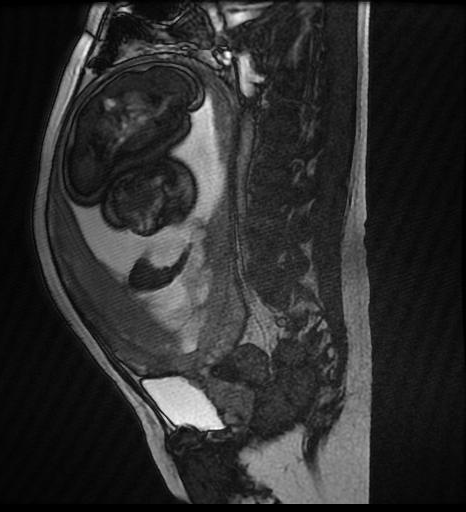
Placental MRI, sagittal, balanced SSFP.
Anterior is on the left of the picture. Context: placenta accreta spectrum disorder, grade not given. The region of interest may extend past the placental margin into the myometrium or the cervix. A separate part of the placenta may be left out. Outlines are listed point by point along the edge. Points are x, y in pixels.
Placenta accreta region of interest: outline 196,59 235,88 239,103 234,163 234,253 237,280 247,313 236,344 208,370 210,388 195,386 177,373 143,376 116,357 62,284 46,218 56,189 87,248 168,332 179,339 179,345 172,353 187,354 197,348 207,315 207,302 212,295 212,270 205,267 204,238 211,234 210,222 230,194 230,171 222,157 212,88.
- The region spans about 65% of the picture's height.